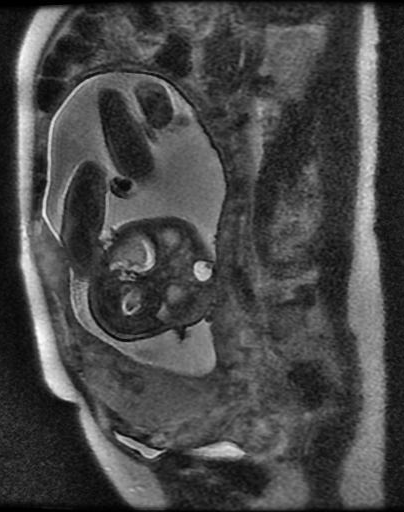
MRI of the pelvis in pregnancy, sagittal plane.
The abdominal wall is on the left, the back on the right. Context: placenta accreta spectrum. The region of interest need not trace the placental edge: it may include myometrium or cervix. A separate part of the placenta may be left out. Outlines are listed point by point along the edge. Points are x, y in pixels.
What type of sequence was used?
Single-shot turbo spin echo.
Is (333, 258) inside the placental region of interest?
No, it lies outside the region.
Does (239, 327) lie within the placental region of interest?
Yes, it is inside.
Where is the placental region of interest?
Placental region of interest: outline 228,193 238,195 247,267 265,302 267,378 278,437 263,447 233,438 161,447 127,437 78,369 69,320 38,265 33,220 39,217 61,253 71,317 83,329 129,356 199,378 217,367 211,323 218,223.